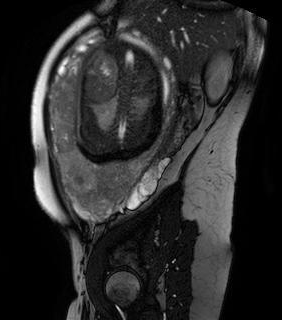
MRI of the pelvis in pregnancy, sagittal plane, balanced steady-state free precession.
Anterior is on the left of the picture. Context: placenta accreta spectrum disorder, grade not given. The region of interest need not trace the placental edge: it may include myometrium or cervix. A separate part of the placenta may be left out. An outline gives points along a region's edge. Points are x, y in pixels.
Position of the region of interest for placenta accreta: outline 73,73 78,73 73,96 75,145 87,162 100,168 134,159 159,138 121,212 101,222 82,218 69,204 46,130 51,89.
From top to bottom the region covers roughly 45% of the picture. It fills about 7% of the picture.